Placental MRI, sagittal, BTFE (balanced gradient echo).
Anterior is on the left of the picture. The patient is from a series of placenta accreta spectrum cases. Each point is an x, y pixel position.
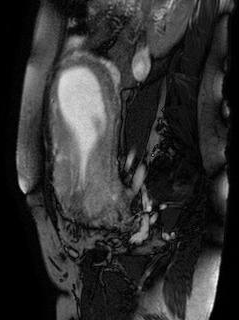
Position of the paraspinal muscle: (174, 62).
Position of the iliopsoas muscle: (143, 98).
Position of the hip bone: (163, 172).
Position of the gluteal muscle: (202, 189).
Position of the placenta: (74, 211) and (121, 213).